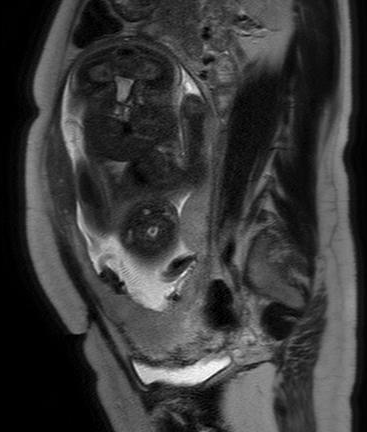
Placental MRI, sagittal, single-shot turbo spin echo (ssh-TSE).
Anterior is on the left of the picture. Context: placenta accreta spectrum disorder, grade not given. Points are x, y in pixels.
Iliopsoas muscle: (259, 105).
Paraspinal muscle: (304, 137).
Fetal trunk: (107, 142).
Amniotic fluid: (108, 250) and (146, 285).
Placenta: (111, 304).